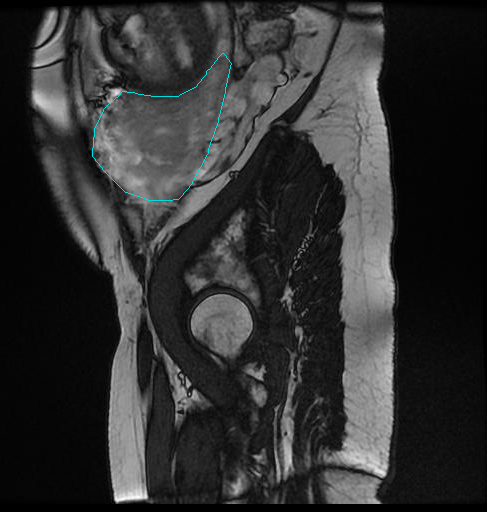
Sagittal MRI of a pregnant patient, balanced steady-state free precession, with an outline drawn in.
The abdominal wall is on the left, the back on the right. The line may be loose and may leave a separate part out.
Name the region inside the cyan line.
The placenta accreta region of interest. It takes up about 4% of the picture's area.